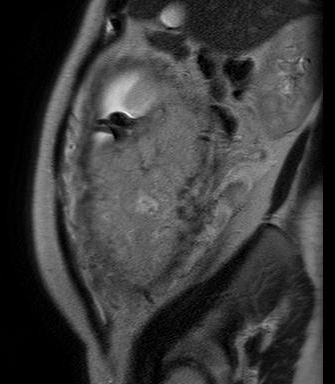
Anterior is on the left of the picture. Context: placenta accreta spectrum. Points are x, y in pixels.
Placental MRI, sagittal, single-shot turbo spin echo (ssh-TSE).
{"maternal liver": "(209, 27)", "amniotic fluid": "(127, 94)", "placenta": "(143, 204)", "iliopsoas muscle": "(187, 311)"}